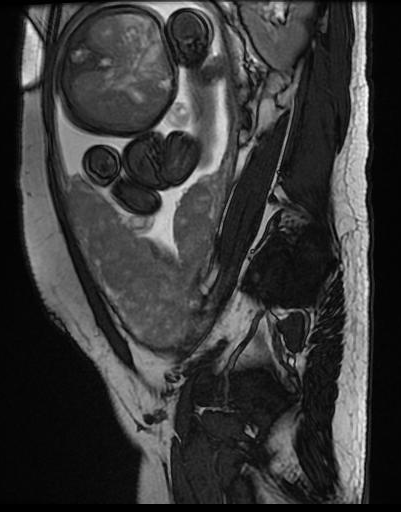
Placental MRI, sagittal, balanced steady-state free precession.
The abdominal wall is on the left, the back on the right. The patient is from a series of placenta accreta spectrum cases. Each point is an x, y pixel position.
Fetal brain: (107, 35).
Fetal limb: (103, 163).
Subcutaneous fat: (56, 268).
Placenta: (151, 279).
Gluteal muscle: (315, 392).
Hip bone: (256, 393).
Hip or thigh muscle: (207, 468).